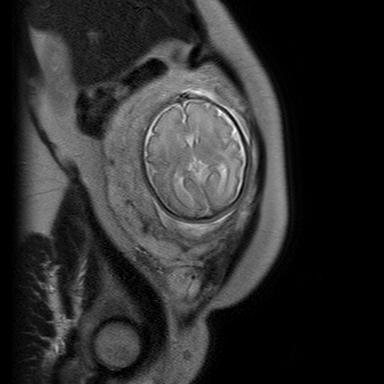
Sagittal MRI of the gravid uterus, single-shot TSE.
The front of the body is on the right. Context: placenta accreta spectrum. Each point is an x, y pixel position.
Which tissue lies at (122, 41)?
Maternal bowel.
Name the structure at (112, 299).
Hip bone.
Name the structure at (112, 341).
Femoral head.
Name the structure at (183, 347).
Hip or thigh muscle.
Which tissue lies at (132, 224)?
Placenta.